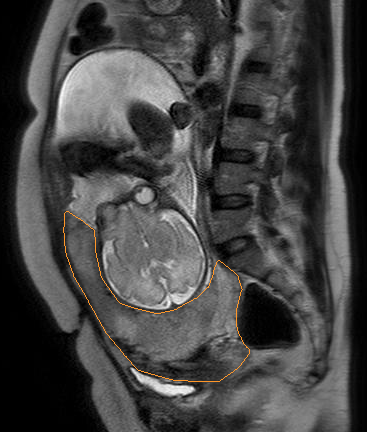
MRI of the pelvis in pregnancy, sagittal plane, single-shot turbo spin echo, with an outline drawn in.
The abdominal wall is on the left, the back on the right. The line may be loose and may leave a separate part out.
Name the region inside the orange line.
The region of interest for placenta accreta. From top to bottom the region covers roughly 40% of the picture.